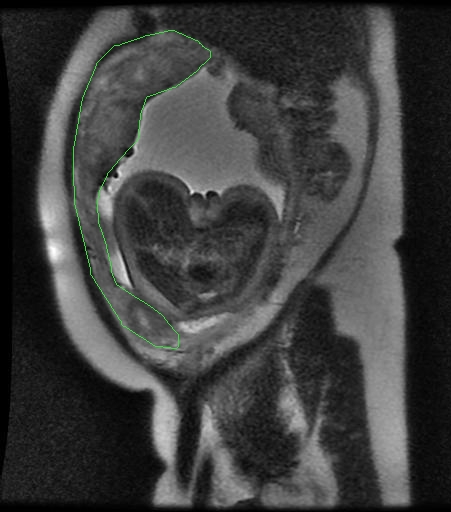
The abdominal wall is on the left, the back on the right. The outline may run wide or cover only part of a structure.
Sagittal MRI of a pregnant patient, single-shot turbo spin echo, with an outline drawn in.
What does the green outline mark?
The region of interest for placenta accreta. It is at most about 20% as thick as it is long. It spans about 60% of the picture's height.